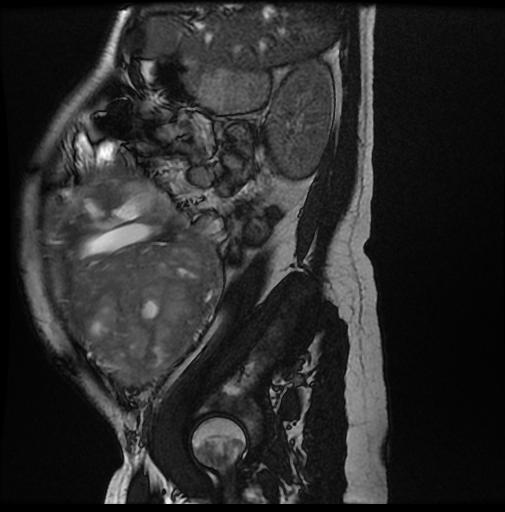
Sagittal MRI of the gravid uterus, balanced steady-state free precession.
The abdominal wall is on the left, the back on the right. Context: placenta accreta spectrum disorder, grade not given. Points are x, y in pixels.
Position of the maternal liver: (227, 36).
Position of the maternal kidney: (297, 150).
Position of the paraspinal muscle: (332, 194).
Position of the placenta: (140, 281) and (79, 305).
Position of the hip bone: (310, 314).
Position of the iliopsoas muscle: (248, 324).
Position of the subcutaneous fat: (361, 394).
Position of the gluteal muscle: (325, 445).